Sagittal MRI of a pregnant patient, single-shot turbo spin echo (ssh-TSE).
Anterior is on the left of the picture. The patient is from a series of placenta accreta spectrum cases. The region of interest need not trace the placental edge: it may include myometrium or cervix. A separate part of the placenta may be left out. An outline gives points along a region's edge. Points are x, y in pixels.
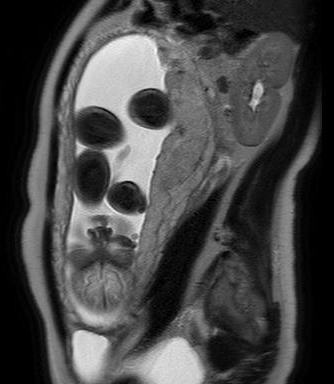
The placenta accreta region of interest fills about 7% of the picture.
Position of the placenta accreta region of interest: outline 162,36 176,41 196,62 213,94 218,132 210,164 127,323 142,223 152,203 150,183 163,144 178,125 167,67 159,53.